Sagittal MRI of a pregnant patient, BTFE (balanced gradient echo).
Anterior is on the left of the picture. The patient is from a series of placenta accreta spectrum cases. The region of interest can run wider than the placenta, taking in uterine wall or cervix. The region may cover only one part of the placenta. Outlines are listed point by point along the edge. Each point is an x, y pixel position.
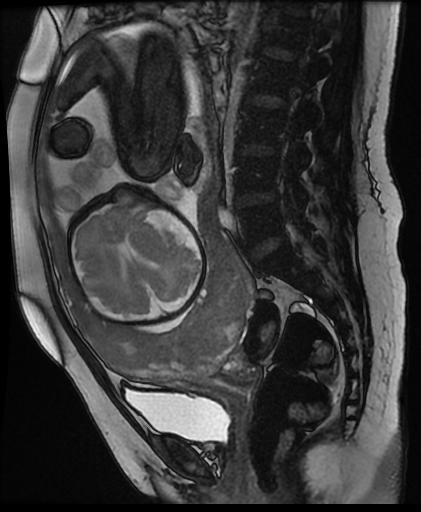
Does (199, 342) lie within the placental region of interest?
Yes, it is inside.
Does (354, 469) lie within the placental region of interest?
No, it is outside.
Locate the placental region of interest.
Placental region of interest: outline 41,156 80,296 104,325 129,326 144,334 162,334 185,320 204,287 207,261 201,191 208,178 219,176 219,218 251,280 248,318 232,356 249,360 258,366 259,373 242,405 231,411 208,395 136,382 107,366 75,323 61,295 41,224.